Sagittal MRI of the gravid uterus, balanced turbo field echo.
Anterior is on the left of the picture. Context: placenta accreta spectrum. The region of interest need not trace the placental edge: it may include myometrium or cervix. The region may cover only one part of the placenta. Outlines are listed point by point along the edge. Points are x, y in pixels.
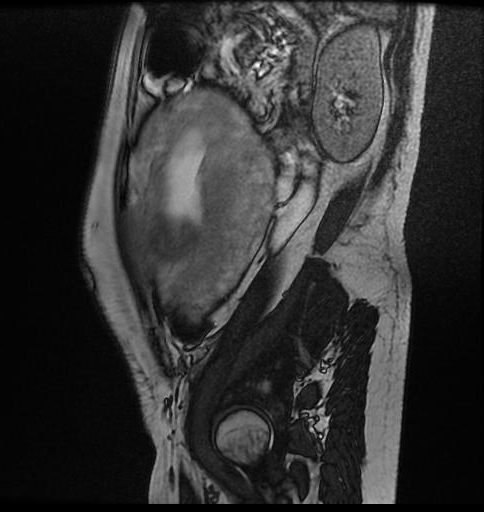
The placental region of interest fills about 4% of the picture.
Placental region of interest: outline (259, 143) (274, 164) (272, 212) (262, 238) (234, 289) (209, 316) (178, 313) (167, 305) (167, 289) (195, 251) (209, 160) (232, 145).